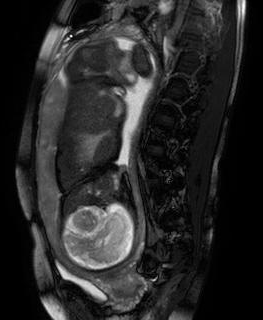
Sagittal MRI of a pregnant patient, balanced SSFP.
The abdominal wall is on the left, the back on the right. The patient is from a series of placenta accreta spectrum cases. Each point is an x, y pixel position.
Maternal bowel: (82, 19).
Maternal vertebral body: (185, 66).
Fetal limb: (74, 68).
Amniotic fluid: (135, 98).
Placenta: (47, 122).
Fetal brain: (101, 227).
Cervix: (107, 287).